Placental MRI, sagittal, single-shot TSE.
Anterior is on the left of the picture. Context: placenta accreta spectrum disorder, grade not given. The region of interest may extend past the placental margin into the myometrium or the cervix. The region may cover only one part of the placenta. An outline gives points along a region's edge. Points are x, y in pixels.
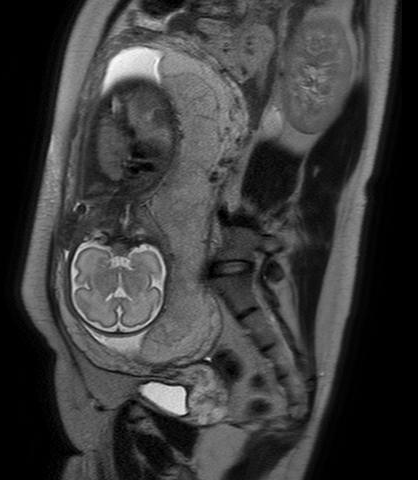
Placenta accreta region of interest: outline 182,37 228,69 246,112 245,144 214,206 203,259 222,327 213,348 193,362 131,376 173,293 177,258 155,203 181,141 180,112 161,76 161,60.
At its thickest the region measures about 20% of its long extent. It fills about 9% of the picture.